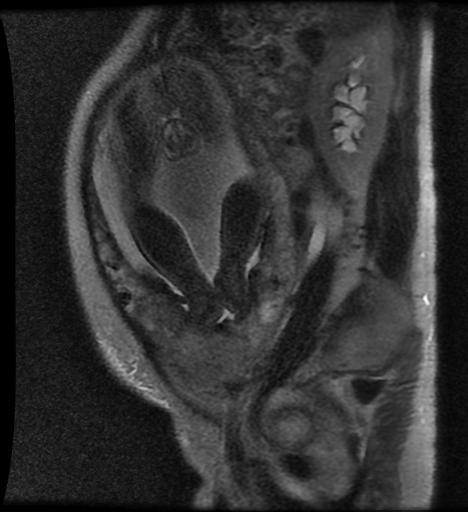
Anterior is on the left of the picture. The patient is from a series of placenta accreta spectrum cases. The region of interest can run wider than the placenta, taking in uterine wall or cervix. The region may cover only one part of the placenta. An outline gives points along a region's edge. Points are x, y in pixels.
Placental MRI, sagittal, single-shot turbo spin echo.
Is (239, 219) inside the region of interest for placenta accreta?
No.
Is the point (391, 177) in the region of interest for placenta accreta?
No.
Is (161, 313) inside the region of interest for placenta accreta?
Yes, it lies within the region.
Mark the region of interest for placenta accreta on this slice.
Region of interest for placenta accreta: outline 278,177 294,240 282,327 263,358 234,381 198,386 147,339 138,310 144,280 184,304 200,327 229,327 246,317 257,261 268,251.